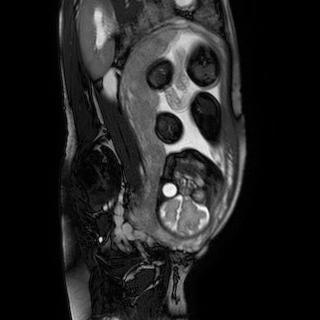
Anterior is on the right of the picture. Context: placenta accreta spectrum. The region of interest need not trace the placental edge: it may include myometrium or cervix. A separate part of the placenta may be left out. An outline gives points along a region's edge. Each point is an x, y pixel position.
Sagittal MRI of a pregnant patient, balanced SSFP.
The placenta accreta region of interest is at most about 15% as thick as it is long. It fills about 5% of the picture.
Placenta accreta region of interest: outline (166, 22) (139, 38) (126, 58) (120, 78) (120, 101) (125, 120) (137, 142) (145, 173) (145, 182) (126, 212) (134, 225) (151, 235) (154, 235) (154, 197) (165, 154) (152, 125) (156, 97) (146, 84) (143, 71) (166, 47) (174, 34) (176, 25).